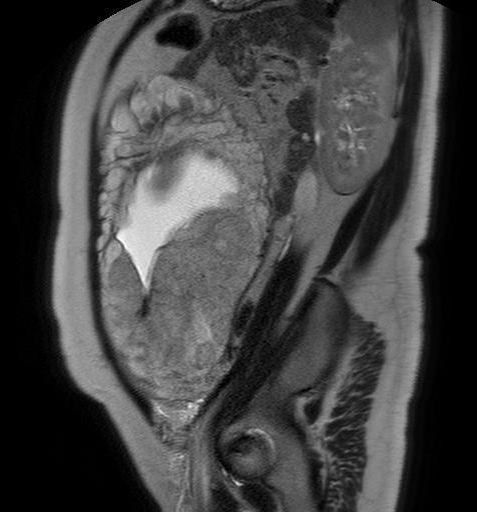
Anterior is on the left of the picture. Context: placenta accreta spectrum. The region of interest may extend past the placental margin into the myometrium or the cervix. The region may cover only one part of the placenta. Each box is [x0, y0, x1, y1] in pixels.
Sagittal MRI of a pregnant patient, single-shot turbo spin echo (ssh-TSE).
Region of interest for placenta accreta: box [100, 189, 267, 405].
Measurements: The region spans about 40% of the picture's height. It takes up about 9% of the picture's area.